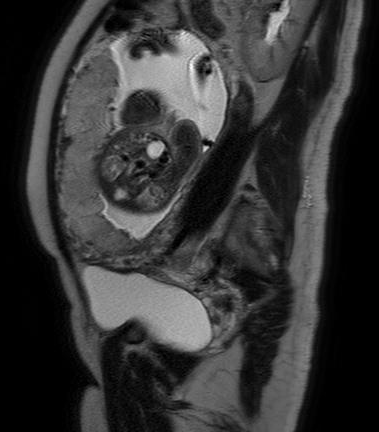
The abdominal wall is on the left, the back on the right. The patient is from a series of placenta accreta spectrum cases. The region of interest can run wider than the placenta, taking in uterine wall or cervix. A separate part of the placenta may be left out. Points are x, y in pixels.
MRI of the pelvis in pregnancy, sagittal plane.
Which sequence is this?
Single-shot TSE.
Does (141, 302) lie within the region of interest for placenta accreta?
No, it is outside.
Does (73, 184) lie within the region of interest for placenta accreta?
Yes, it lies within the region.
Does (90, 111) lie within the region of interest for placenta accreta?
Yes, it is inside.